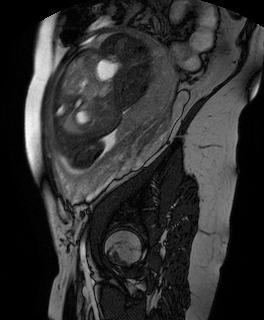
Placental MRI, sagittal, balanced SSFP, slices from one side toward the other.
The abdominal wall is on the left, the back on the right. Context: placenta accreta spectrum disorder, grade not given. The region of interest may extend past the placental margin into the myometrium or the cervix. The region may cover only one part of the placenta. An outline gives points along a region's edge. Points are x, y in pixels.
Image 1: region of interest for placenta accreta, outline 129,27 164,44 176,79 164,131 148,147 133,150 116,145 119,126 124,115 148,92 153,65 152,52.
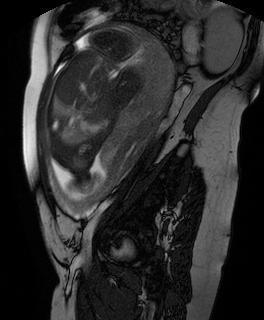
Image 2: region of interest, outline 139,28 158,37 168,51 175,65 176,84 146,147 111,190 101,157 116,125 145,84 142,38 132,29.
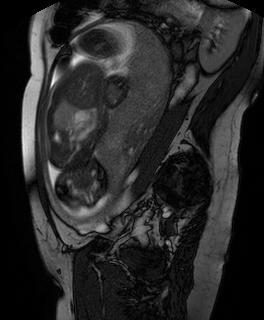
Image 3: region of interest, outline 140,23 158,32 169,55 172,78 157,126 115,194 98,156 98,146 111,115 130,92 129,70 137,52 134,27.
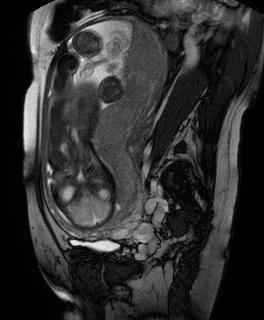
Image 4: region of interest, outline 136,17 155,29 165,45 165,77 142,147 141,212 132,221 114,226 121,218 120,189 113,168 96,145 96,129 102,112 123,94.
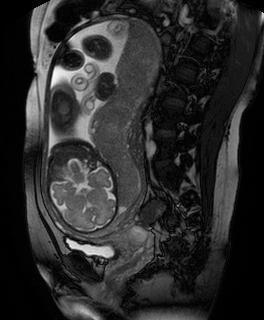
Image 5: region of interest, outline 131,15 145,20 154,30 162,61 143,125 146,191 142,203 130,215 121,210 112,166 89,131 92,115 112,99 119,87 118,63 127,47.
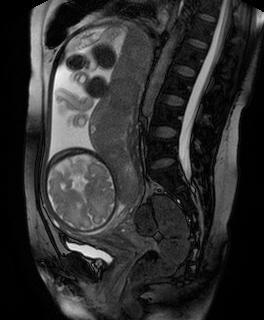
Image 6: region of interest, outline 135,22 152,32 156,50 138,112 143,197 133,210 131,221 138,234 153,238 153,242 146,251 129,257 87,239 99,233 125,207 117,190 115,174 90,134 90,124 98,103 109,89 129,25.
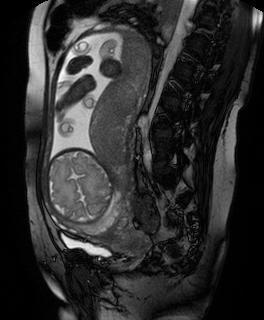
Image 7: region of interest, outline 126,23 143,35 151,49 146,98 136,114 134,126 132,176 128,191 130,207 122,200 112,175 93,145 89,129 92,114 103,93 124,76 124,34 121,28.
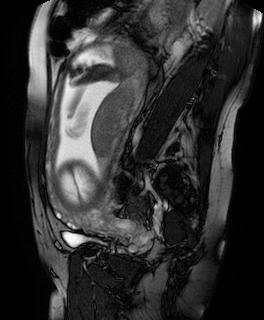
Image 8: region of interest, outline 121,37 144,53 148,75 144,101 116,172 105,179 92,144 92,128 98,109 122,82 115,56 115,42.